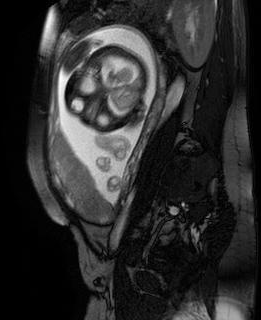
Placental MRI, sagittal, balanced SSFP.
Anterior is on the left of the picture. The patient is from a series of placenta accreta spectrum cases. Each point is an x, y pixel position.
Position of the maternal bowel: (81, 23).
Position of the amniotic fluid: (83, 139).
Position of the umbilical cord: (119, 148).
Position of the iliopsoas muscle: (161, 177).
Position of the gluteal muscle: (235, 187).
Position of the hip bone: (206, 205).
Position of the placenta: (93, 207).